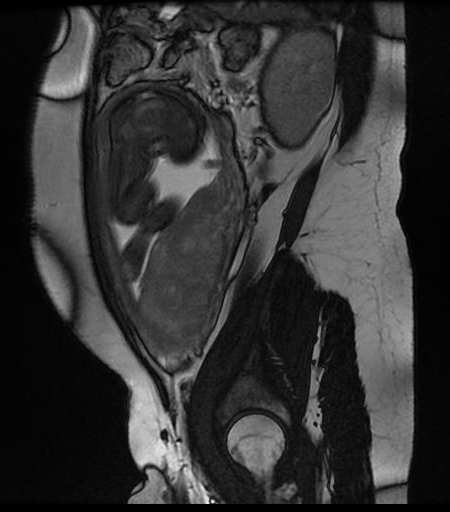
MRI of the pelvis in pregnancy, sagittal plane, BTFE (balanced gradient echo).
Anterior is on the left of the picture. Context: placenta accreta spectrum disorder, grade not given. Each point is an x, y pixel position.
Paraspinal muscle: (354, 60).
Maternal bowel: (200, 64).
Maternal kidney: (294, 111).
Fetal limb: (125, 142).
Subcutaneous fat: (340, 212).
Placenta: (149, 300).
Hip bone: (271, 375).
Gluteal muscle: (347, 437).